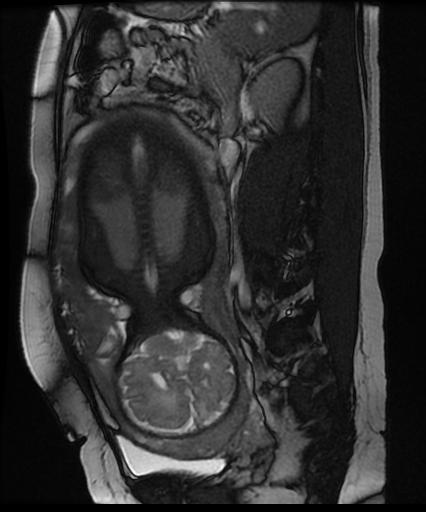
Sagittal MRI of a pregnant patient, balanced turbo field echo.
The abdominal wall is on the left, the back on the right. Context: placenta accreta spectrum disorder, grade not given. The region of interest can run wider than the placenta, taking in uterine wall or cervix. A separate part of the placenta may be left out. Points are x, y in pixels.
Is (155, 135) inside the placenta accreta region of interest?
No, it is outside.
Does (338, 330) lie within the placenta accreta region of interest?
No.
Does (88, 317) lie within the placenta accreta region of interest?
Yes.